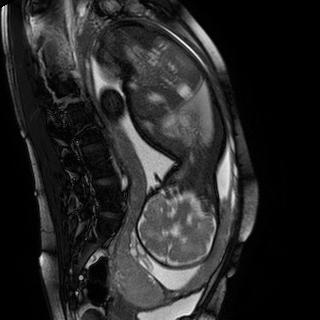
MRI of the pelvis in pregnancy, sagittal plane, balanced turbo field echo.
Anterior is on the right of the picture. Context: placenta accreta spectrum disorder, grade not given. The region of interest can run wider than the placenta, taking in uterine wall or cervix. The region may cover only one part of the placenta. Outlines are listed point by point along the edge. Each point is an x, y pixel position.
The placenta accreta region of interest takes up about 6% of the picture's area. It spans about 60% of the picture's height.
Position of the placenta accreta region of interest: outline 111,122 104,124 125,165 129,182 129,208 120,231 109,247 108,312 114,317 130,318 138,309 157,307 203,286 227,248 232,227 232,204 225,200 220,233 207,261 191,282 177,291 166,289 136,261 128,249 130,233 144,204 145,177 128,138.